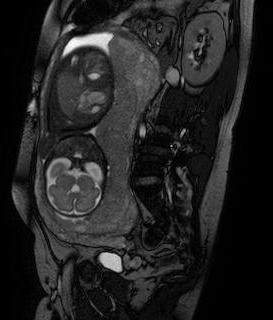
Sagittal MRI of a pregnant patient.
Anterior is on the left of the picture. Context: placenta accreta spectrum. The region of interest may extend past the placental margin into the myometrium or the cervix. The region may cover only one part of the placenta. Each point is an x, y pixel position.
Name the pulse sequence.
Balanced steady-state free precession.
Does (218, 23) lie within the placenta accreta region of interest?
No, it is outside.
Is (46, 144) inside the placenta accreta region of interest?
No, it lies outside the region.
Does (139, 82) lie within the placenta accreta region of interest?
Yes.